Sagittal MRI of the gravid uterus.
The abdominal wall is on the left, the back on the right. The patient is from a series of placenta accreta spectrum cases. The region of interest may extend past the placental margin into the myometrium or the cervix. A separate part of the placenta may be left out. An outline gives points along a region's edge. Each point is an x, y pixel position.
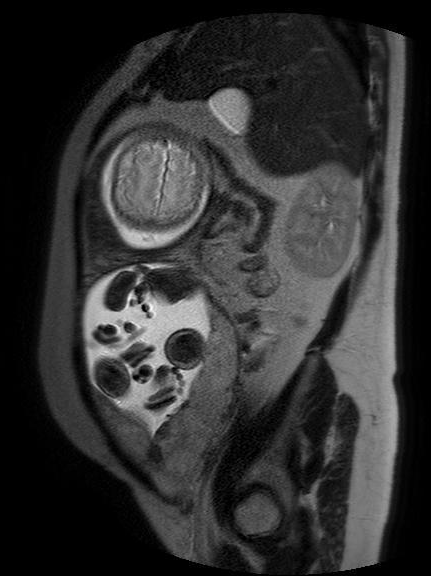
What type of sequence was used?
Single-shot turbo spin echo (ssh-TSE).
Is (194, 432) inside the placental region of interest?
Yes, it lies within the region.
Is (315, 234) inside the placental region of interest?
No, it lies outside the region.
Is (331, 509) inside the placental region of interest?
No, it is outside.
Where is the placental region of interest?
Placental region of interest: outline 213,306 231,326 236,350 234,388 227,417 213,449 186,486 162,487 116,440 98,405 95,388 113,403 117,412 138,421 153,443 195,389 213,328.